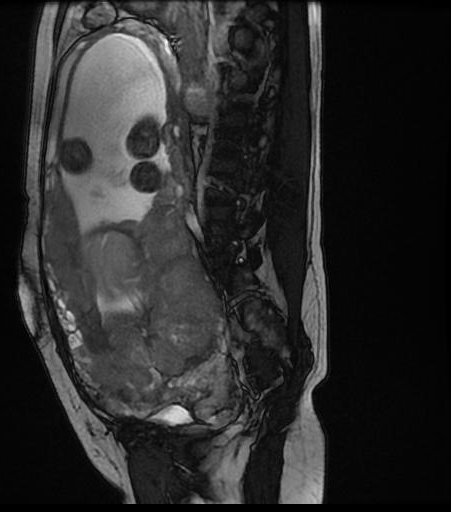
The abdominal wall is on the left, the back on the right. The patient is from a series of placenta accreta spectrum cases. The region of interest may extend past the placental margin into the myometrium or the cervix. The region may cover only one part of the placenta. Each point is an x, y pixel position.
Sagittal MRI of the gravid uterus, balanced SSFP.
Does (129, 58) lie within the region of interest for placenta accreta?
No, it lies outside the region.
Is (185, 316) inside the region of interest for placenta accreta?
Yes, it lies within the region.
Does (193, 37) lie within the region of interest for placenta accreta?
No, it is outside.